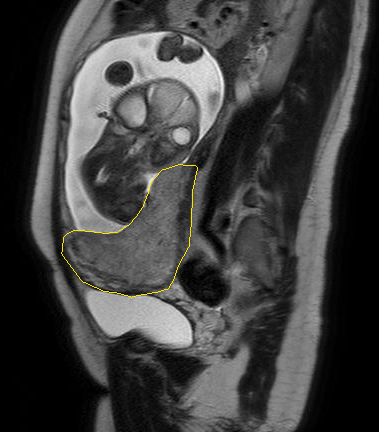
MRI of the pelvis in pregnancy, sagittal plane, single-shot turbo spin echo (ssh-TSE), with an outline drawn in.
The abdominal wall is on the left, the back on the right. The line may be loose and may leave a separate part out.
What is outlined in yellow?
The placenta accreta region of interest. From top to bottom the region covers roughly 30% of the picture. It fills about 6% of the picture.